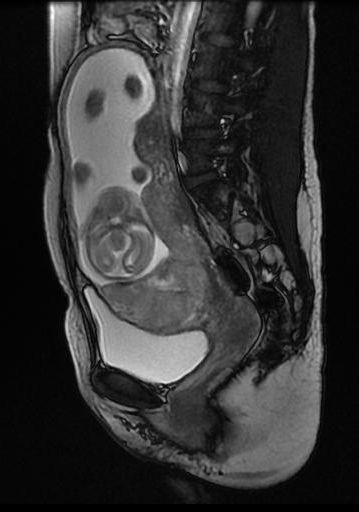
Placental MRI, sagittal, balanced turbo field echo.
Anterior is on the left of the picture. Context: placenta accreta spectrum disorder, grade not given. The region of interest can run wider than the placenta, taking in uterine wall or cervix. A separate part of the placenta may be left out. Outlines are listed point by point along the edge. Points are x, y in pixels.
Measurements: The placenta accreta region of interest spans about 30% of the picture's height. It fills about 7% of the picture.
Placenta accreta region of interest: outline (150, 181) (172, 182) (192, 206) (216, 266) (251, 305) (256, 335) (250, 340) (213, 343) (202, 331) (147, 332) (120, 319) (103, 300) (97, 284) (137, 282) (169, 252) (140, 201).